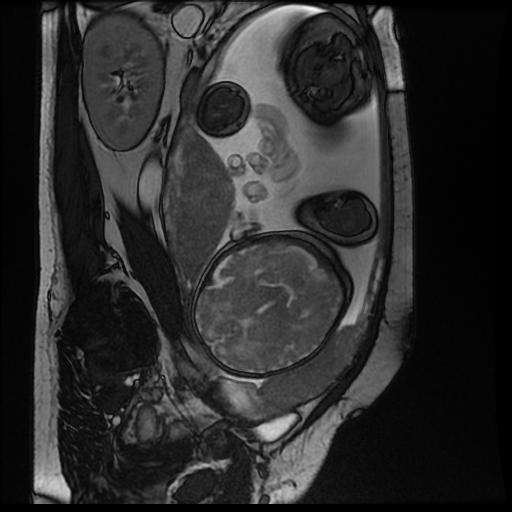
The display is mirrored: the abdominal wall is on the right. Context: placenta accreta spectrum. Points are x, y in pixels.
MRI of the pelvis in pregnancy, sagittal plane, balanced turbo field echo.
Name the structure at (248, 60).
Amniotic fluid.
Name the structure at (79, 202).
Paraspinal muscle.
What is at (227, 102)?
Fetal limb.
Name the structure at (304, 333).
Fetal brain.
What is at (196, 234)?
Placenta.